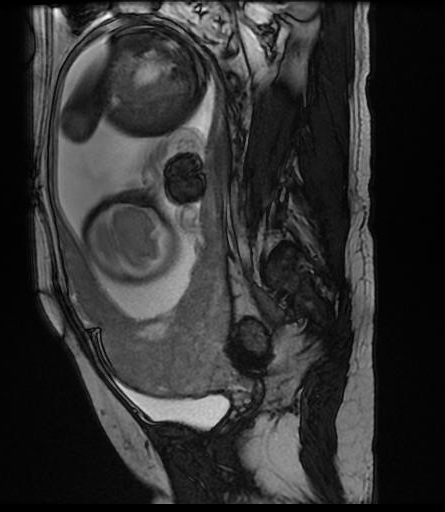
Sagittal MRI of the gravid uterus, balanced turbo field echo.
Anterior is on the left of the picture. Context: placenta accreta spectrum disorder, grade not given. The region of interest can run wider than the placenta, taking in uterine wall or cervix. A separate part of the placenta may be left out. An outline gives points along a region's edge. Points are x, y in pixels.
Position of the placenta accreta region of interest: outline 214,154 224,207 226,350 233,368 259,378 263,389 243,405 216,392 167,398 128,390 108,363 99,332 84,326 73,306 59,256 55,208 106,298 122,313 145,320 168,312 187,291 202,254 201,205.
Measurements: From top to bottom the region covers roughly 50% of the picture.